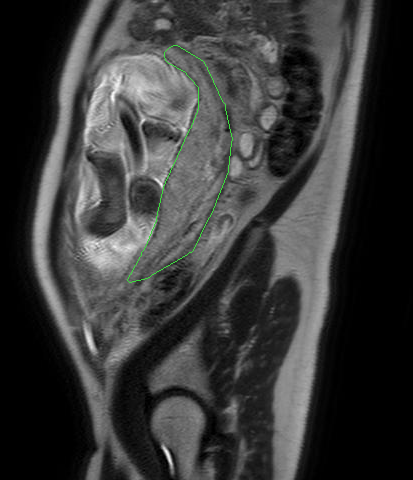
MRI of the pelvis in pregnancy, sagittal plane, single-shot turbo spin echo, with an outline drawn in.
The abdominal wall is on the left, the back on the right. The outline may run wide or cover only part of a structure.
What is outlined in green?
The region of interest for placenta accreta. It takes up about 4% of the picture's area. At its thickest the region measures about 20% of its long extent.